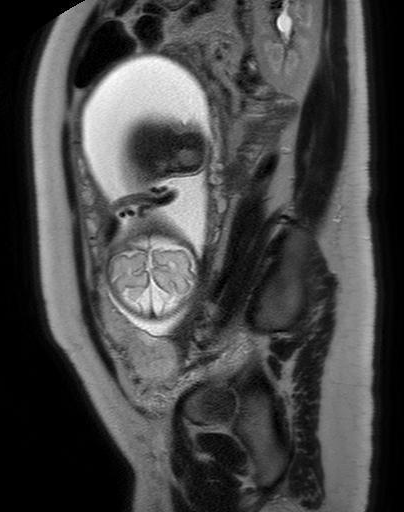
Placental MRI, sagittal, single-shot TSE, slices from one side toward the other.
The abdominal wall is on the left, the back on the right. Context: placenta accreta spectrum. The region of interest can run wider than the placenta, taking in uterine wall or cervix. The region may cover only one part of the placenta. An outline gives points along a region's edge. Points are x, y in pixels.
Image 1: placental region of interest, outline (104, 296) (132, 324) (155, 338) (164, 338) (176, 353) (176, 374) (169, 386) (148, 386) (134, 373) (105, 322).
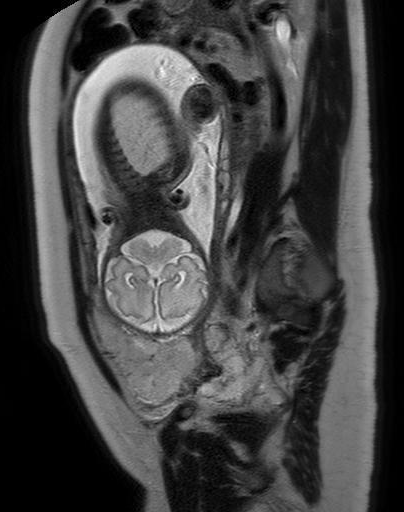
Image 2: region of interest, outline (215, 277) (250, 357) (247, 386) (239, 399) (206, 397) (190, 390) (151, 405) (145, 403) (108, 352) (93, 309) (100, 303) (140, 336) (170, 341) (192, 333) (203, 321) (214, 298).
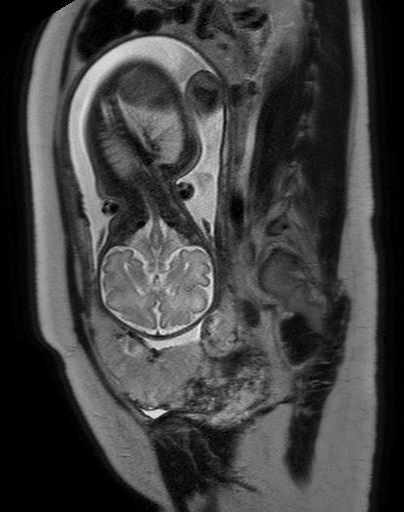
Image 3: region of interest, outline (217, 214) (225, 230) (239, 320) (256, 347) (262, 371) (248, 387) (209, 408) (147, 407) (122, 393) (97, 346) (89, 323) (80, 226) (100, 303) (154, 353) (200, 340) (218, 300).
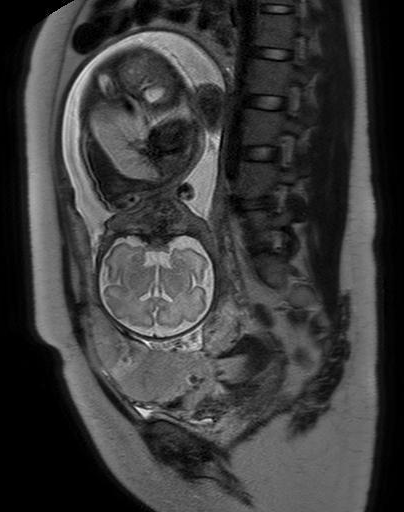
Image 4: region of interest, outline (70, 206) (86, 232) (99, 307) (147, 350) (204, 347) (204, 327) (221, 282) (219, 221) (226, 212) (230, 247) (244, 294) (275, 348) (267, 367) (244, 392) (201, 418) (182, 418) (166, 408) (139, 406) (124, 396) (91, 337) (84, 271) (70, 229).
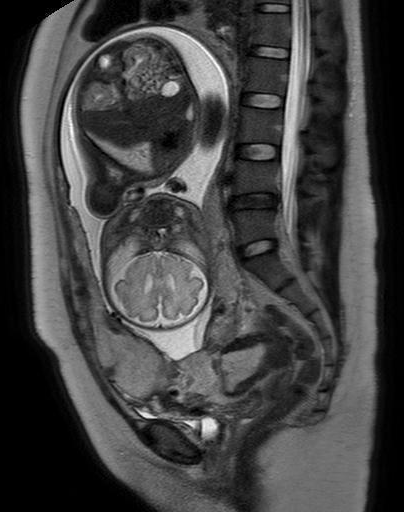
Image 5: region of interest, outline (221, 168) (235, 259) (290, 353) (288, 383) (265, 409) (247, 417) (163, 417) (129, 404) (99, 366) (76, 281) (68, 211) (81, 226) (105, 310) (170, 360) (180, 359) (206, 345) (214, 258) (205, 198).
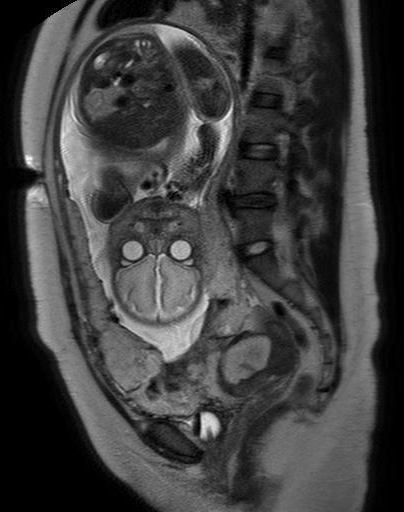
Image 6: region of interest, outline (221, 171) (226, 225) (241, 264) (289, 334) (296, 358) (292, 374) (229, 411) (201, 413) (199, 423) (145, 417) (122, 397) (85, 338) (60, 201) (64, 195) (78, 216) (85, 264) (109, 317) (151, 350) (169, 355) (198, 331) (202, 229).
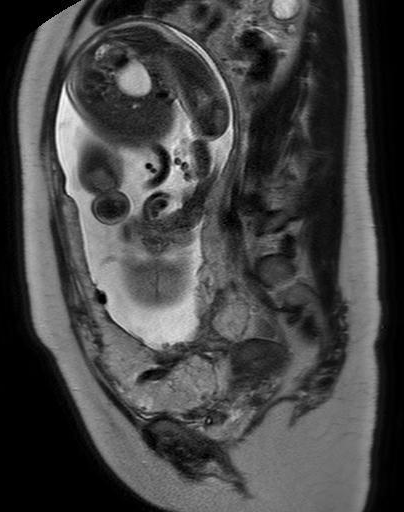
Image 7: region of interest, outline (237, 151) (229, 192) (264, 305) (288, 342) (286, 367) (267, 395) (228, 417) (146, 419) (117, 394) (98, 364) (61, 220) (63, 198) (80, 219) (87, 271) (106, 317) (144, 348) (184, 350) (202, 335) (205, 215).
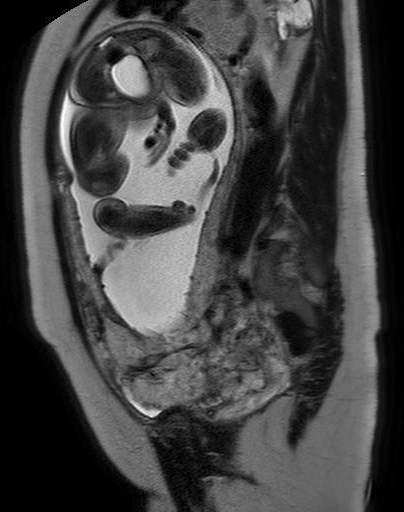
Image 8: region of interest, outline (232, 162) (228, 198) (216, 232) (215, 258) (229, 272) (236, 302) (282, 355) (286, 377) (277, 391) (254, 395) (252, 387) (240, 400) (205, 412) (145, 405) (120, 379) (109, 349) (87, 316) (75, 262) (69, 194) (82, 247) (106, 300) (129, 326) (147, 335) (165, 336) (183, 315) (187, 283) (209, 208).
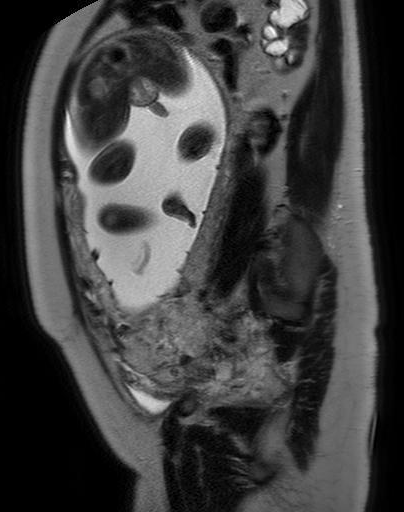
Image 9: region of interest, outline (224, 154) (225, 212) (205, 280) (207, 303) (248, 317) (278, 367) (278, 395) (194, 388) (154, 394) (121, 370) (86, 306) (74, 228) (123, 310) (145, 311) (164, 302) (182, 281).
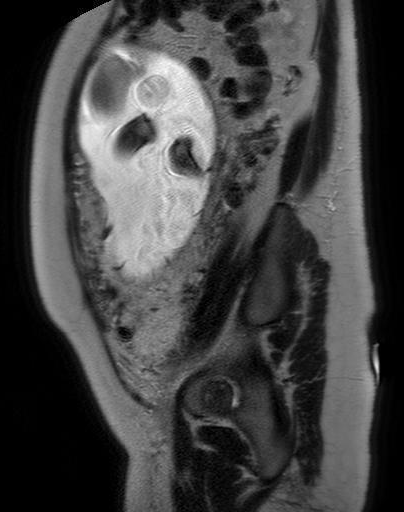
Image 10: region of interest, outline (84, 184) (99, 196) (103, 251) (109, 268) (132, 278) (158, 275) (182, 247) (208, 203) (219, 209) (209, 256) (183, 322) (163, 355) (136, 352) (111, 325) (91, 291) (79, 249) (78, 211).
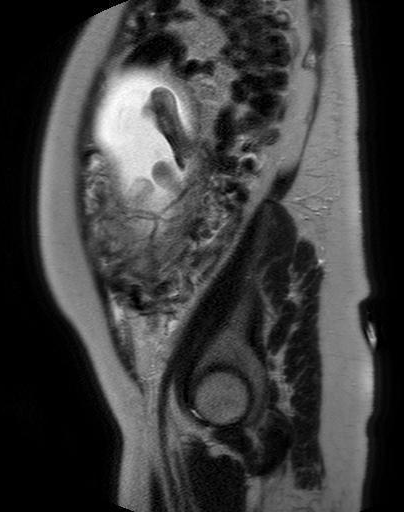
Image 11: region of interest, outline (93, 168) (115, 188) (124, 224) (155, 234) (202, 182) (206, 232) (195, 266) (178, 283) (136, 303) (108, 280) (86, 200).